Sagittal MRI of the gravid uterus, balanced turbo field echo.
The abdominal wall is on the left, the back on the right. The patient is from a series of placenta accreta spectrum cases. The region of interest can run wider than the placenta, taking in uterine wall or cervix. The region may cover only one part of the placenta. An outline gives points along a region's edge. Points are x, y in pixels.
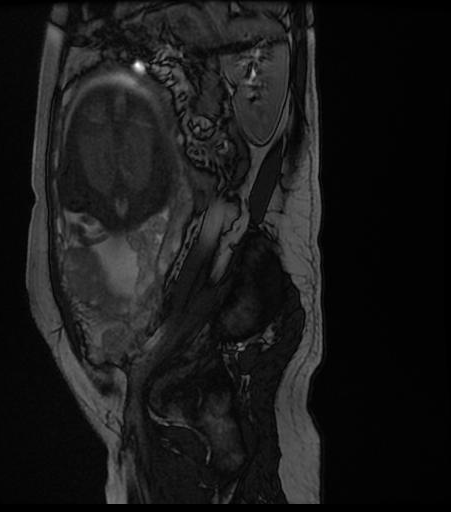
From top to bottom the region of interest for placenta accreta covers roughly 25% of the picture. It takes up about 3% of the picture's area.
{"region of interest for placenta accreta": "outline 73,246 117,294 138,298 157,279 163,295 155,329 130,361 102,367 88,360 59,257"}